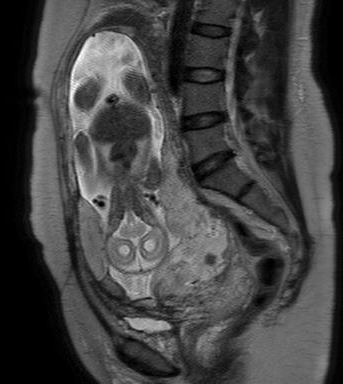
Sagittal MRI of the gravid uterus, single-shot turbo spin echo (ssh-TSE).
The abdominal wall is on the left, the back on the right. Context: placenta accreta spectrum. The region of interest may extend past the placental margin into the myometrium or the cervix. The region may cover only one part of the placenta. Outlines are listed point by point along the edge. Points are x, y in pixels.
{"placental region of interest": "outline 178,137 193,190 232,234 251,288 239,308 224,318 174,320 117,314 92,290 81,258 72,221 79,194 99,217 106,275 129,301 153,297 153,275 180,240 169,233 167,206 159,196 163,154"}
The region spans about 50% of the picture's height.